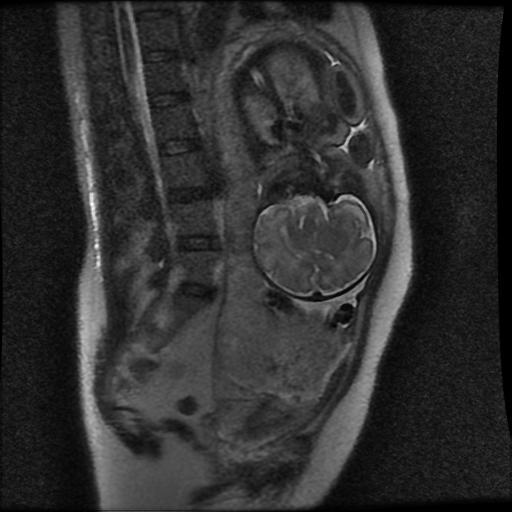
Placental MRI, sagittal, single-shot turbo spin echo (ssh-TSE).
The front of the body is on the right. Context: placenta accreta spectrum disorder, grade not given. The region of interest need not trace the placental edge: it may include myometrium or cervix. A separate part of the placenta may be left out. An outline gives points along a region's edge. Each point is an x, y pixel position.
Position of the placental region of interest: outline 239,154 223,154 228,187 216,423 219,446 251,449 320,414 348,352 344,334 311,313 279,312 267,303 250,254 256,183.
The region fills about 7% of the picture. At its thickest the region measures about 40% of its long extent.